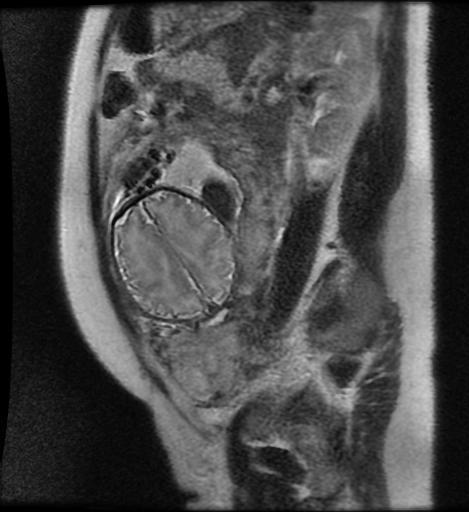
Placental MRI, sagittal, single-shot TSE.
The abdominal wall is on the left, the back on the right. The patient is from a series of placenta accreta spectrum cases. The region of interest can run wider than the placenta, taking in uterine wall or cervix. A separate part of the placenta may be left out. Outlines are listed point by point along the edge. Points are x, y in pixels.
Position of the region of interest for placenta accreta: outline (222, 121) (258, 133) (281, 167) (283, 181) (274, 249) (244, 380) (236, 394) (205, 403) (167, 371) (138, 327) (149, 320) (175, 328) (218, 325) (230, 309) (238, 282) (239, 220) (245, 194) (218, 162) (208, 142) (206, 127).
The region is at most about 25% as thick as it is long.